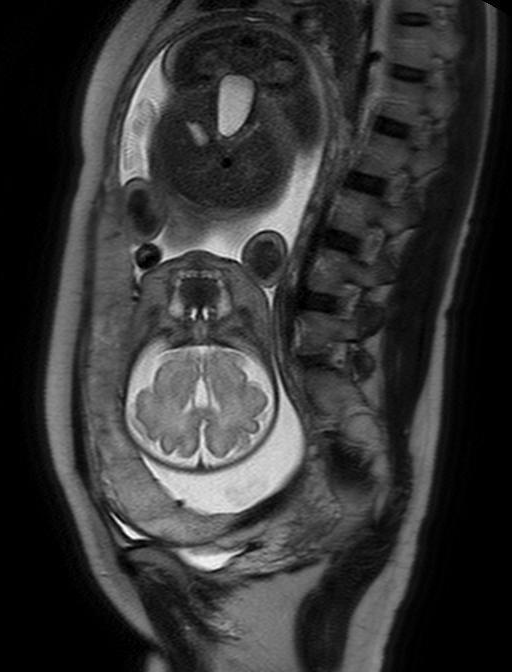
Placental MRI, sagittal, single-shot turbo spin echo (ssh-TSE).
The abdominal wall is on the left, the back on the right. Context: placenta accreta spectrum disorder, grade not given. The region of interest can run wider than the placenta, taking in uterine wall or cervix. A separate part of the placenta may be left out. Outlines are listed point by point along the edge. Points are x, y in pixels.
Placenta accreta region of interest: outline (110, 171) (130, 294) (119, 347) (119, 415) (132, 458) (175, 506) (221, 518) (266, 503) (316, 456) (334, 509) (334, 524) (319, 536) (194, 555) (129, 524) (106, 501) (85, 440) (76, 381) (93, 279) (92, 228).
The region takes up about 6% of the picture's area.